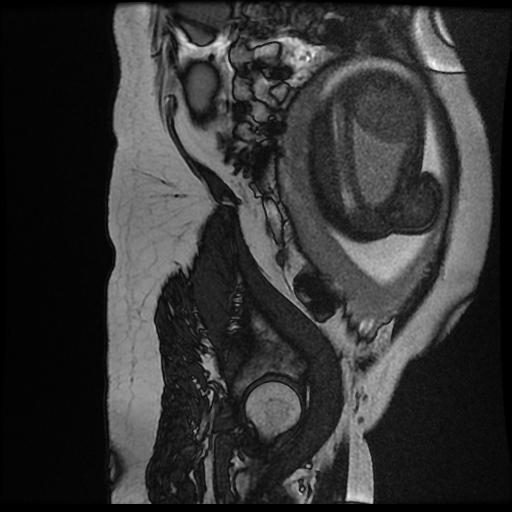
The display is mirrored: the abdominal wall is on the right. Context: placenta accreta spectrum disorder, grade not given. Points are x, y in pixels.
Sagittal MRI of the gravid uterus, balanced SSFP.
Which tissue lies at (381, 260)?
Amniotic fluid.
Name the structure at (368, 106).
Fetal trunk.
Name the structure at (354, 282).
Placenta.
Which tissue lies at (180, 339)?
Gluteal muscle.
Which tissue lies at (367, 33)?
Maternal bowel.